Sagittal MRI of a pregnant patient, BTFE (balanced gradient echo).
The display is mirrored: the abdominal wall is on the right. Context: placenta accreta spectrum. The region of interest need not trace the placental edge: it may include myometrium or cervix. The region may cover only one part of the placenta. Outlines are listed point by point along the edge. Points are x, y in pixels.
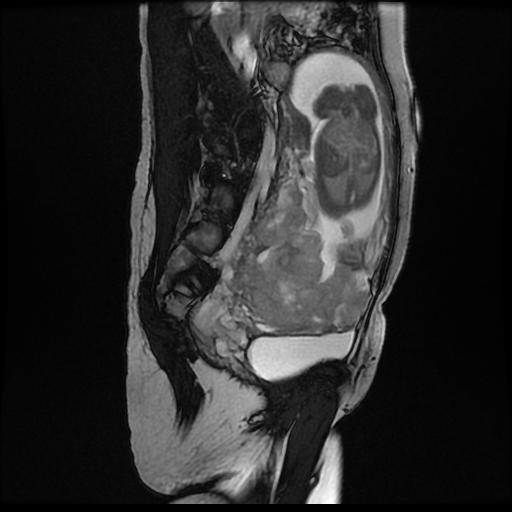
The placenta accreta region of interest spans about 40% of the picture's height. It is at most about 45% as thick as it is long.
Position of the placenta accreta region of interest: outline 287,145 248,235 188,317 194,343 212,358 245,354 266,336 349,329 369,300 383,229 341,245 335,270 321,281 318,238 307,228 319,210 313,160 305,149.